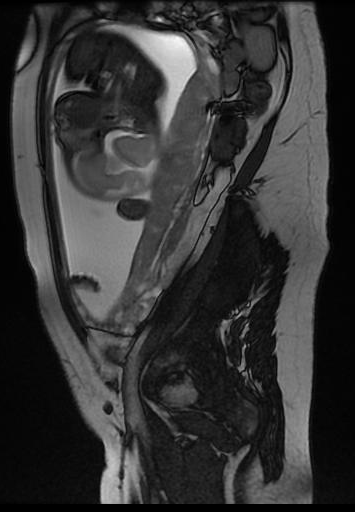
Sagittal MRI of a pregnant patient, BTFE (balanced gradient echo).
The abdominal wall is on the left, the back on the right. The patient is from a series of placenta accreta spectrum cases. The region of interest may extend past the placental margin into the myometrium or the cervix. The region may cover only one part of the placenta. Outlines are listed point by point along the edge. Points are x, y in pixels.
Placental region of interest: outline 200,65 214,74 220,90 206,110 213,115 213,130 188,222 162,265 157,301 139,327 131,335 102,329 128,282 154,201 171,126.
The region takes up about 5% of the picture's area. It spans about 55% of the picture's height.